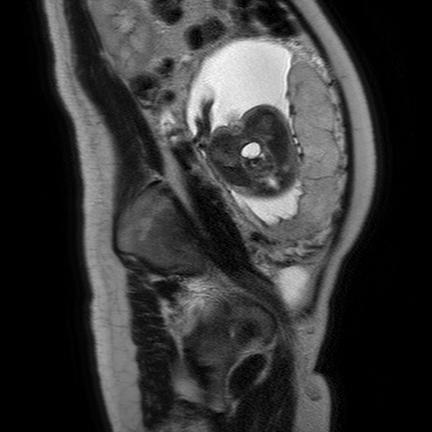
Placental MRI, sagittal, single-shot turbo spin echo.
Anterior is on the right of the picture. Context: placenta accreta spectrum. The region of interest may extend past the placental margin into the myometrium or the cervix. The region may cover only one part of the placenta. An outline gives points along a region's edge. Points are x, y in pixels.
The placenta accreta region of interest takes up about 5% of the picture's area.
Position of the placenta accreta region of interest: outline (305, 54) (297, 54) (291, 66) (291, 87) (309, 188) (294, 223) (260, 232) (268, 264) (306, 258) (326, 245) (338, 226) (347, 187) (349, 152) (337, 87) (323, 59).